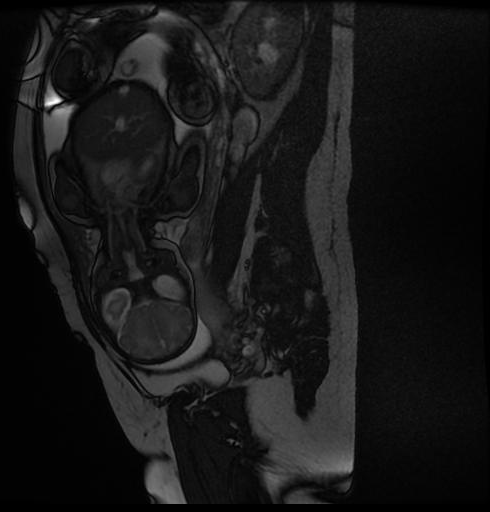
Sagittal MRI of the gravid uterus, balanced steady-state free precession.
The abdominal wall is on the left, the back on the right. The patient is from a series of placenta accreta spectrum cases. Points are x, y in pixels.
Maternal kidney: (293, 37).
Fetal trunk: (140, 119).
Subcutaneous fat: (326, 204) and (325, 455).
Placenta: (189, 239).
Myometrium: (211, 320).